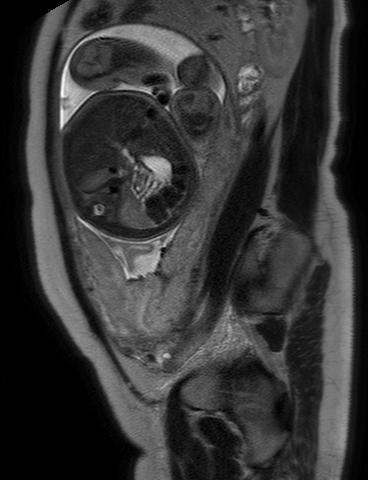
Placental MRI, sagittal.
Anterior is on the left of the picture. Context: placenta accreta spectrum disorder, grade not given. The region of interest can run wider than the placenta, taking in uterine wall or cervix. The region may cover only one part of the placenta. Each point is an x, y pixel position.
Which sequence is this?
Single-shot turbo spin echo (ssh-TSE).
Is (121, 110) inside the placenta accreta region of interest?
No, it is outside.
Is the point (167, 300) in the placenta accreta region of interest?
Yes, it lies within the region.